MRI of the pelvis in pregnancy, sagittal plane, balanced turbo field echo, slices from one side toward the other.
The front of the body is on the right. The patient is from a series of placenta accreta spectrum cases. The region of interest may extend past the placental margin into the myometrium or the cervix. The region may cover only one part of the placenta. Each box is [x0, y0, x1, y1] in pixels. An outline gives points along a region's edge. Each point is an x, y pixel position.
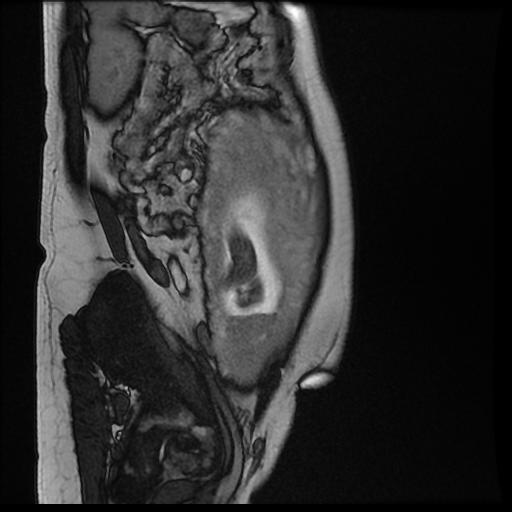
Image 1: region of interest for placenta accreta, box [211, 313, 297, 387].
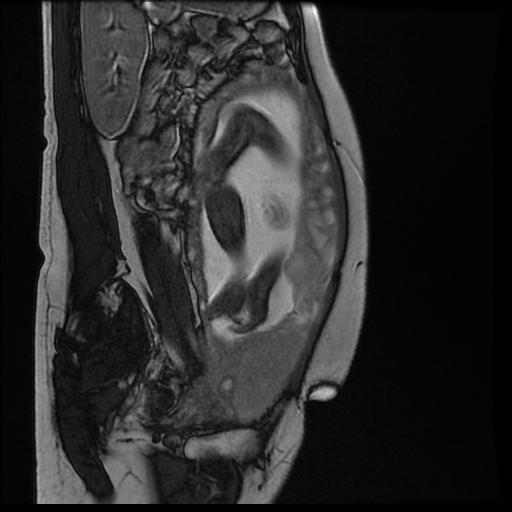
Image 2: region of interest, outline 314,306 280,327 238,341 220,339 210,331 202,382 210,399 240,420 258,417 282,393 296,366 318,315.
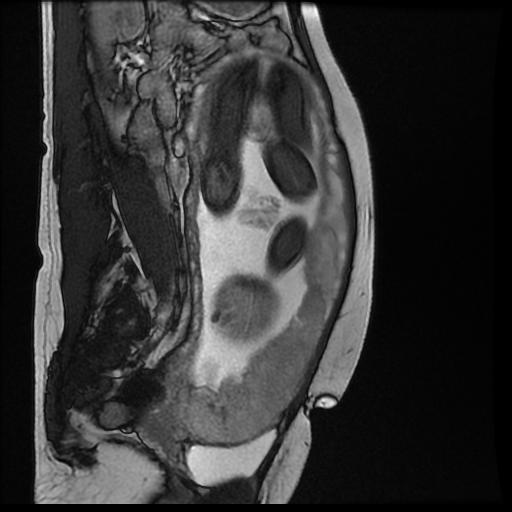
Image 3: region of interest, outline 314,235 310,235 305,255 307,284 302,302 278,337 248,360 247,380 235,386 230,379 218,385 215,394 187,386 188,351 168,360 167,401 150,411 141,426 162,452 174,456 193,443 232,445 250,439 275,424 287,409 314,364 338,283 330,251.
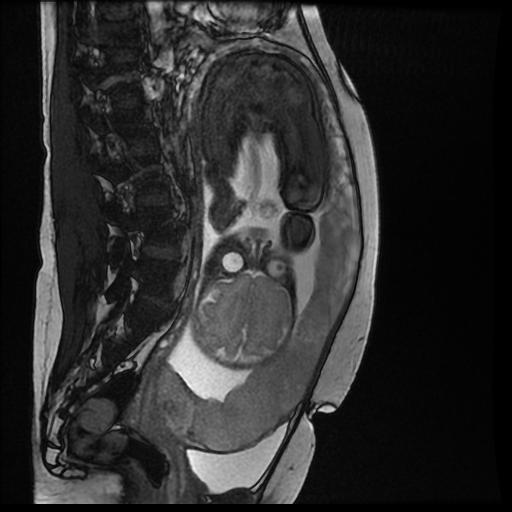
Image 4: region of interest, outline 326,217 320,220 323,241 313,292 278,358 258,367 240,387 231,388 223,405 199,400 151,358 144,364 142,388 126,410 128,424 158,445 231,451 269,434 299,405 360,260 355,229 344,220.
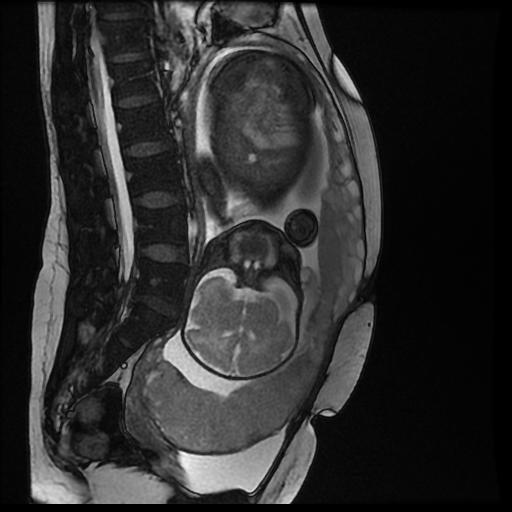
Image 5: region of interest, outline 325,197 319,303 299,355 282,371 232,391 224,400 193,387 174,366 161,361 156,347 146,346 126,394 127,430 141,442 174,447 171,440 188,451 232,451 265,438 300,406 319,373 343,292 343,230 338,212.
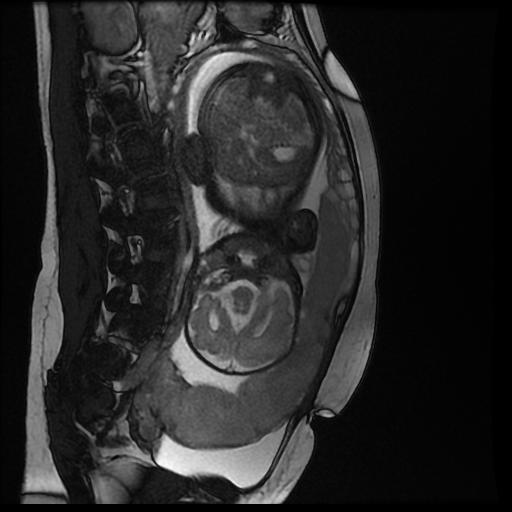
Image 6: region of interest, outline 322,195 318,272 286,362 243,381 234,398 179,382 165,355 129,396 125,416 132,436 144,443 157,437 159,427 183,446 224,447 261,437 297,409 321,368 332,326 346,311 361,257 353,222.
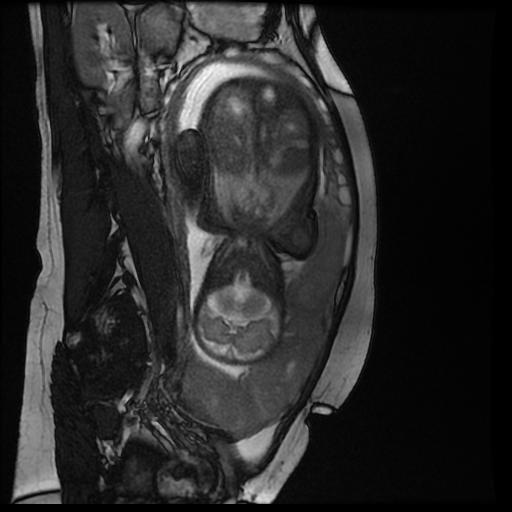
Image 7: region of interest, outline 327,197 318,246 287,290 292,313 284,343 240,379 199,360 187,341 187,410 213,429 242,437 278,419 309,377 341,300 355,231 349,207.
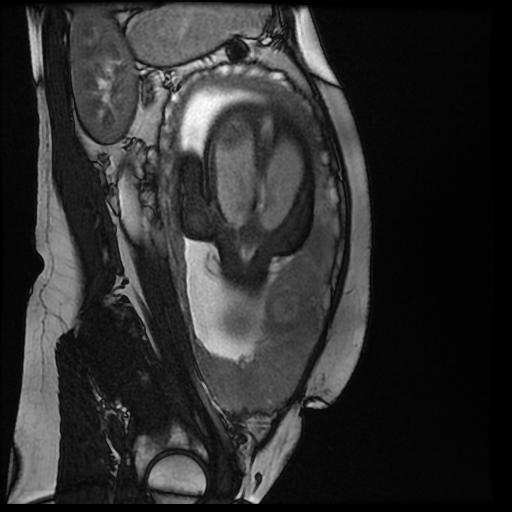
Image 8: region of interest, outline 323,220 276,279 253,360 232,363 196,342 202,375 228,413 275,410 288,400 313,352 343,251 340,231.
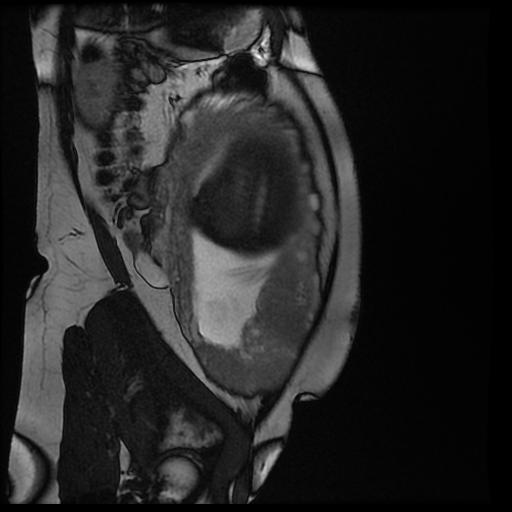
Image 9: region of interest, outline 296,251 284,253 262,286 258,313 245,326 243,348 224,350 195,341 195,353 209,378 235,394 254,394 283,381 310,330 320,294 303,254.